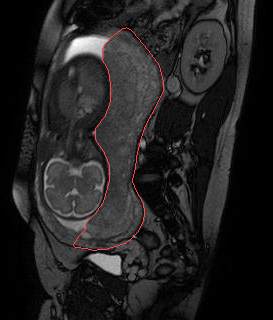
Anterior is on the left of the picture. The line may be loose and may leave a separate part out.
Sagittal MRI of a pregnant patient, balanced turbo field echo, with an outline drawn in.
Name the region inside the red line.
The placenta accreta region of interest. It spans about 70% of the picture's height.